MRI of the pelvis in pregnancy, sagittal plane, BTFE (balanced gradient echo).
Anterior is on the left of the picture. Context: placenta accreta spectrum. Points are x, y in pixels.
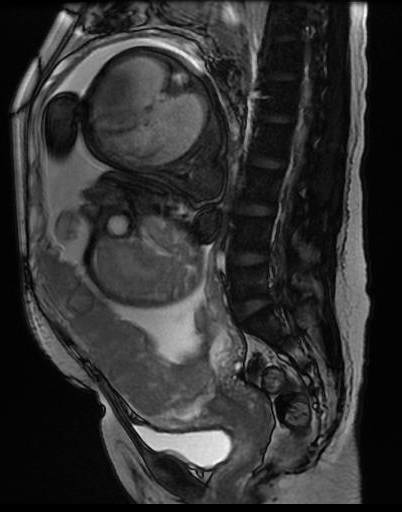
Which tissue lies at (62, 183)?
Amniotic fluid.
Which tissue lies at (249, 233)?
Maternal vertebral body.
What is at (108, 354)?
Placenta.
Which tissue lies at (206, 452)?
Maternal bladder.